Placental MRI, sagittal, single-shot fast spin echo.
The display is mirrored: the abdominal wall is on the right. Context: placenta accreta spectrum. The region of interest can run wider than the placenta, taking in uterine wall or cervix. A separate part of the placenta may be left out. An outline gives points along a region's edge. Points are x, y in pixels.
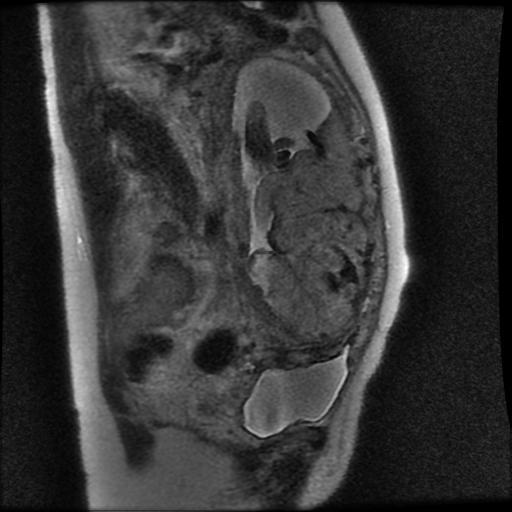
Measurements: From top to bottom the placenta accreta region of interest covers roughly 50% of the picture. It is at most about 40% as thick as it is long.
Placenta accreta region of interest: outline 341,94 318,124 317,149 296,159 272,205 269,235 278,252 257,254 248,270 250,298 265,327 291,350 323,361 354,324 367,276 375,194 369,145.